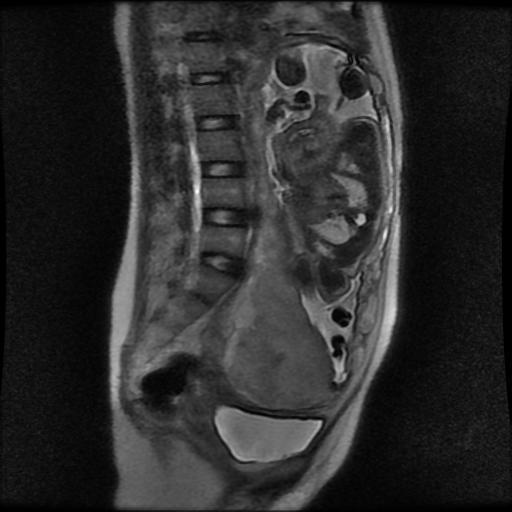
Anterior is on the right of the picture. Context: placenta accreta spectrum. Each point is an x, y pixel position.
MRI of the pelvis in pregnancy, sagittal plane, single-shot turbo spin echo.
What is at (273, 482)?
Pubic bone.
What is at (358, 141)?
Fetal limb.
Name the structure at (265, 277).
Placenta.